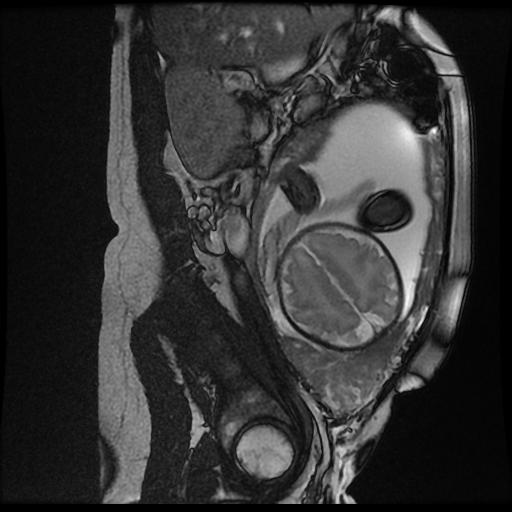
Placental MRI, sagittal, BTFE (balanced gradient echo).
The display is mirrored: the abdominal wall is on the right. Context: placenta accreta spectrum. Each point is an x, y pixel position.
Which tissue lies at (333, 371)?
Placenta.
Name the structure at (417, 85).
Maternal bowel.
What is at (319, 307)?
Fetal brain.
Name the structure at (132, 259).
Subcutaneous fat.
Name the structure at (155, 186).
Paraspinal muscle.